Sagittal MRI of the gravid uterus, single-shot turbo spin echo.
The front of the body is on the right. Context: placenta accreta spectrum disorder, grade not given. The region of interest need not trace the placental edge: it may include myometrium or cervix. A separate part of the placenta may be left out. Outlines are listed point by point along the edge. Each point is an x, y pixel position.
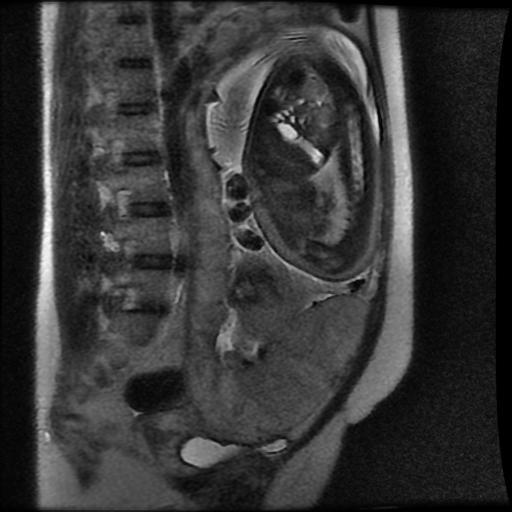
The placental region of interest spans about 75% of the picture's height.
{"placental region of interest": "outline (219, 67) (177, 107) (187, 211) (185, 381) (200, 432) (256, 444) (327, 399) (352, 352) (364, 307) (349, 294) (322, 302) (264, 343) (258, 361) (222, 364) (214, 337) (226, 311) (221, 296) (228, 234) (203, 115)"}